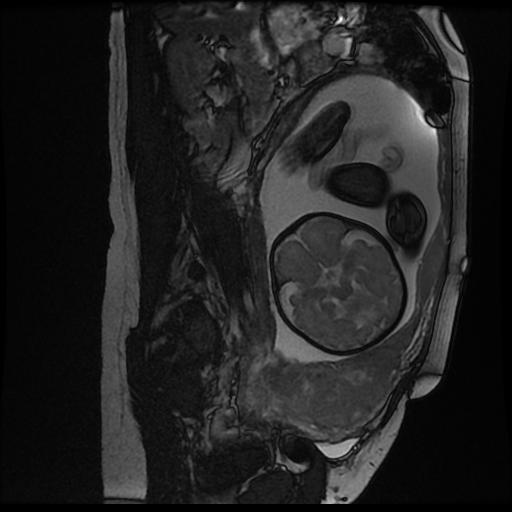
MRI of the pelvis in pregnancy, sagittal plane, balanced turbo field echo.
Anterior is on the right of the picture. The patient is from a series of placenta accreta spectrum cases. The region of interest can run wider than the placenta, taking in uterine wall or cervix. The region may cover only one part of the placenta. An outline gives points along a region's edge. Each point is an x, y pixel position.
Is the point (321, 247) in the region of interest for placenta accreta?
No, it lies outside the region.
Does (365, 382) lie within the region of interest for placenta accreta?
Yes.
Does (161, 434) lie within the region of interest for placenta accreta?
No.
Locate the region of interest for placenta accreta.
Region of interest for placenta accreta: outline 441,223 423,252 415,310 374,350 301,368 265,344 243,349 236,400 246,427 289,426 311,441 361,436 418,359 444,251.